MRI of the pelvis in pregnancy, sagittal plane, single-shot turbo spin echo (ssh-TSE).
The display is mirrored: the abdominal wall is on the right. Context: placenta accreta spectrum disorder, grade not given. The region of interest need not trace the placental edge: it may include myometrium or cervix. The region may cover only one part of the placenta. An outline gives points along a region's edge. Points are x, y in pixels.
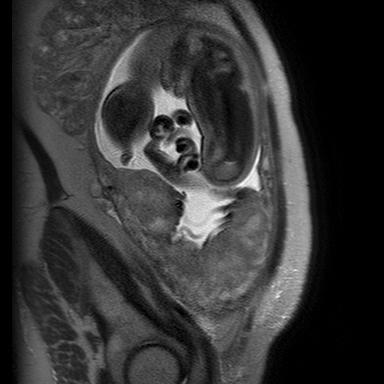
From top to bottom the placental region of interest covers roughly 40% of the picture.
Position of the placental region of interest: outline (97, 159) (107, 195) (161, 280) (185, 305) (199, 316) (220, 320) (248, 301) (268, 272) (276, 242) (273, 195) (263, 191) (258, 196) (247, 189) (229, 230) (212, 239) (200, 254) (189, 243) (170, 245) (178, 206) (172, 190) (154, 173) (117, 171).